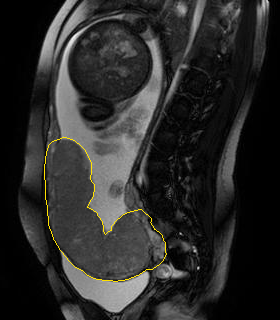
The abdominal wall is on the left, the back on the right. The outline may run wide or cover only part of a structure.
Sagittal MRI of a pregnant patient, balanced steady-state free precession, with an outline drawn in.
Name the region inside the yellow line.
The region of interest for placenta accreta. At its thickest the region measures about 30% of its long extent. It spans about 45% of the picture's height.